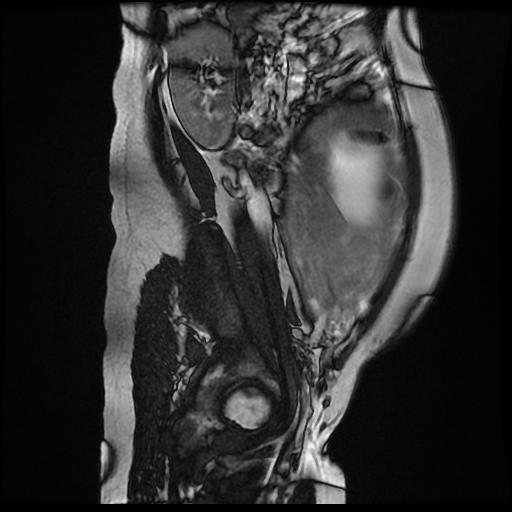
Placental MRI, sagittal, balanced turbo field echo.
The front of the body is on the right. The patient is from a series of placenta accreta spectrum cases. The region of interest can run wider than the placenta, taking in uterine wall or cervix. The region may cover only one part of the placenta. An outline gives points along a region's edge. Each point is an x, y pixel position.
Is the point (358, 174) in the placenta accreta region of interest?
No.
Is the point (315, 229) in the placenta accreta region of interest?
Yes, it is inside.
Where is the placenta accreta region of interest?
Placenta accreta region of interest: outline 324,120 292,146 282,197 284,246 313,299 362,312 399,220 406,179 382,221 362,229 349,225 326,184.